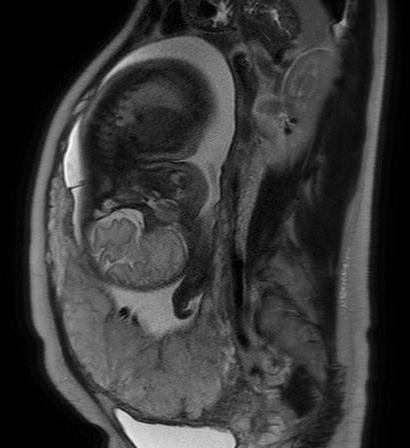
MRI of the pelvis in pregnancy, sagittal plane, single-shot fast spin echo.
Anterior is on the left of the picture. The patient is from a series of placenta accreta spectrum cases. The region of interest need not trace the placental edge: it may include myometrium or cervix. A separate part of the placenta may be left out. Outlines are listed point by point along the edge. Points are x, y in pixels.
Region of interest for placenta accreta: outline 75,254 87,281 107,293 109,313 154,345 184,336 197,323 221,274 244,377 228,410 181,423 164,421 137,415 110,395 84,368 65,330 60,295.
- From top to bottom the region covers roughly 40% of the picture.
- It fills about 9% of the picture.